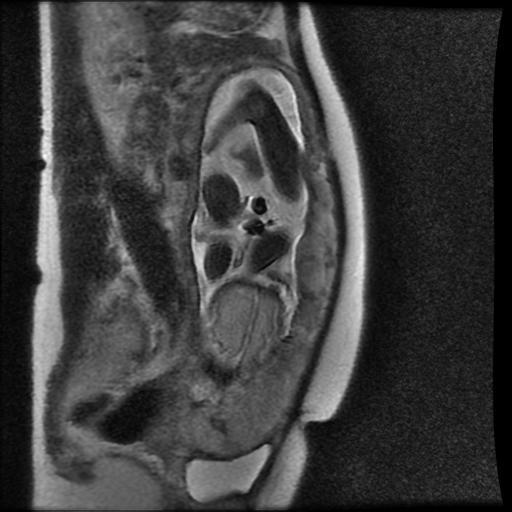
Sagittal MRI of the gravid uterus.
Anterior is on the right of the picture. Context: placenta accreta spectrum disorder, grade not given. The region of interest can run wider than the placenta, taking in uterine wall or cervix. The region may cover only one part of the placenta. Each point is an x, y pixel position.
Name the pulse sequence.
Single-shot fast spin echo.
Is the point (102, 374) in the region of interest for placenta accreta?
No, it lies outside the region.
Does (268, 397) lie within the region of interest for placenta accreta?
Yes, it lies within the region.
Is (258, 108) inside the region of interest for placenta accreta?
No, it is outside.